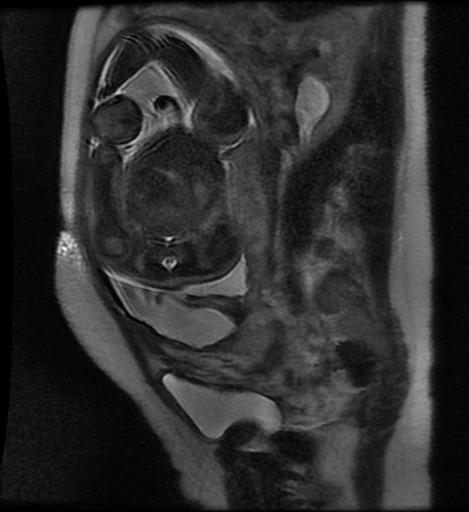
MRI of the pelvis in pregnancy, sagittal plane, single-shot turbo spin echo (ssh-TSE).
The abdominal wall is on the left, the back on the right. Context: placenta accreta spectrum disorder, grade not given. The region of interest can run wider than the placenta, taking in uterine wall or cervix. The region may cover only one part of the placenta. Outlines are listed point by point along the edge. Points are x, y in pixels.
From top to bottom the placenta accreta region of interest covers roughly 50% of the picture. At its thickest the region measures about 30% of its long extent.
Position of the placenta accreta region of interest: outline 247,142 266,149 274,164 277,260 290,307 319,340 313,366 285,392 200,379 170,364 138,323 198,347 236,335 255,276 229,157.